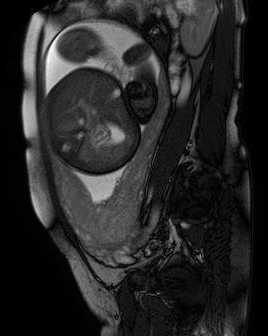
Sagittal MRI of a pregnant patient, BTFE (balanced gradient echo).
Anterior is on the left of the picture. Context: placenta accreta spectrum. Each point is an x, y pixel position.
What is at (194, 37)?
Maternal kidney.
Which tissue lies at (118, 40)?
Amniotic fluid.
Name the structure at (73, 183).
Placenta.
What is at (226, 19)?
Paraspinal muscle.